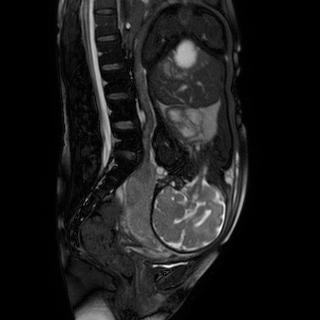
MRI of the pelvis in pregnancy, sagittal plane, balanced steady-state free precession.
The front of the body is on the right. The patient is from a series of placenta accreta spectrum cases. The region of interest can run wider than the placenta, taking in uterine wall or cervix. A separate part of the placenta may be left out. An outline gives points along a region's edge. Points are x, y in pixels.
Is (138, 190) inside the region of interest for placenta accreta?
Yes.
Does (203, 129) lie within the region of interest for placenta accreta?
No, it lies outside the region.
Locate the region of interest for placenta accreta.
Region of interest for placenta accreta: outline 142,28 135,39 133,71 137,94 146,118 144,127 145,154 143,166 123,186 124,207 120,226 125,234 120,242 124,248 136,251 143,256 161,258 175,254 158,243 151,234 148,225 148,208 156,175 149,164 148,144 151,116 141,81 138,58.